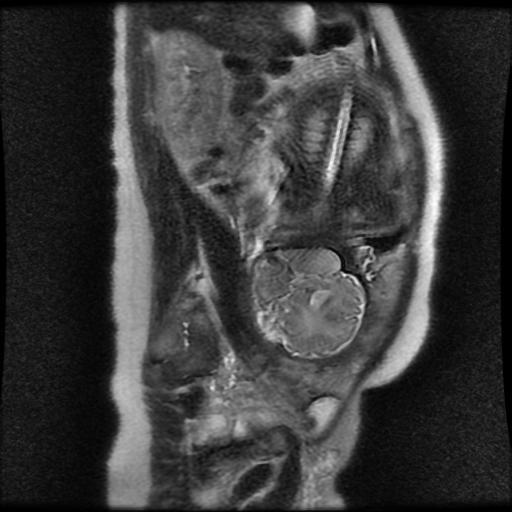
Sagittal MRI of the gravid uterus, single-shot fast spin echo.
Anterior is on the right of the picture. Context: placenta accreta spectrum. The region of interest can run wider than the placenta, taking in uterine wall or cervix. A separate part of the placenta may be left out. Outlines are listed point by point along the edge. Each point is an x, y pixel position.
Position of the placenta accreta region of interest: outline (405, 249) (372, 276) (369, 282) (370, 308) (349, 351) (325, 359) (275, 356) (270, 369) (280, 380) (303, 388) (340, 393) (358, 380) (375, 357) (392, 322) (404, 282).
- The region fills about 2% of the picture.